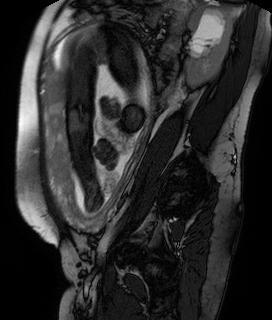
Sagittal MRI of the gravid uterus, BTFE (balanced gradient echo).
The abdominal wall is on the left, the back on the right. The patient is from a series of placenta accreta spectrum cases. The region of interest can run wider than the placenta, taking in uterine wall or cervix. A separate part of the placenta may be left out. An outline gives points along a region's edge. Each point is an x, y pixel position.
Position of the placental region of interest: outline (54, 42) (50, 58) (53, 68) (61, 70) (64, 84) (64, 144) (73, 195) (80, 213) (88, 218) (100, 213) (103, 219) (91, 231) (75, 226) (53, 199) (44, 161) (38, 81) (42, 62).
From top to bottom the region covers roughly 60% of the picture. It is at most about 15% as thick as it is long.